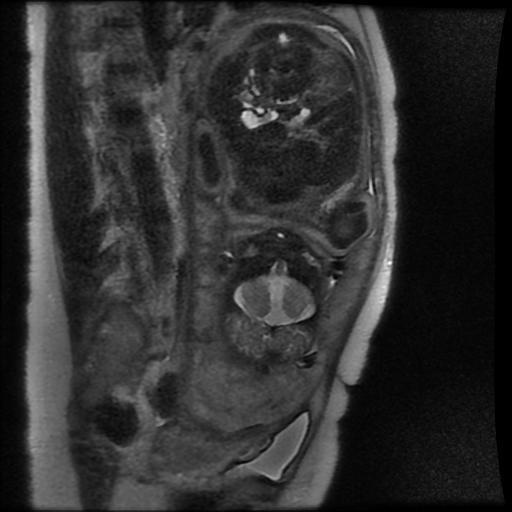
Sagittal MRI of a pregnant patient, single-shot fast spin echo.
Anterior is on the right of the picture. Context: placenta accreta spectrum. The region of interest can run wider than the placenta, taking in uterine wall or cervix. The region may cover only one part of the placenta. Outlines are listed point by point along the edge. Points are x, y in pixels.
- From top to bottom the placenta accreta region of interest covers roughly 50% of the picture.
- It takes up about 6% of the picture's area.
Position of the placenta accreta region of interest: outline 189,188 193,323 183,356 179,396 207,440 236,443 280,428 311,399 360,287 370,241 360,244 348,261 309,360 294,369 236,362 226,346 212,278 221,213.